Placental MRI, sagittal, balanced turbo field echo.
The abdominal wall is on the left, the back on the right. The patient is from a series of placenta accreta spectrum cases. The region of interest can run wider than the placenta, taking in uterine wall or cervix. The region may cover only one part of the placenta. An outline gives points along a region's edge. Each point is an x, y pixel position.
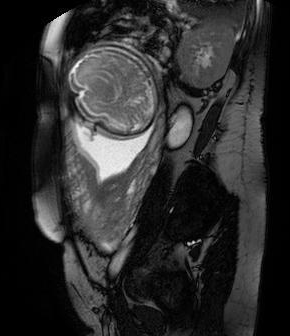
Position of the region of interest for placenta accreta: outline (70, 132) (100, 181) (123, 173) (143, 151) (161, 149) (136, 215) (110, 251) (87, 239) (72, 215) (67, 170).
The region takes up about 6% of the picture's area. From top to bottom the region covers roughly 35% of the picture.